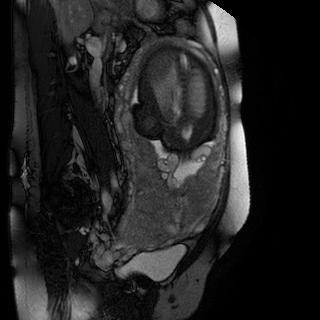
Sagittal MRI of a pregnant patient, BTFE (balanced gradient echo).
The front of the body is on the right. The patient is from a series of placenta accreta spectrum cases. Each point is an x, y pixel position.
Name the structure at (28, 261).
Subcutaneous fat.
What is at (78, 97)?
Iliopsoas muscle.
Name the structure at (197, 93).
Fetal trunk.
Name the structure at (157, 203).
Placenta.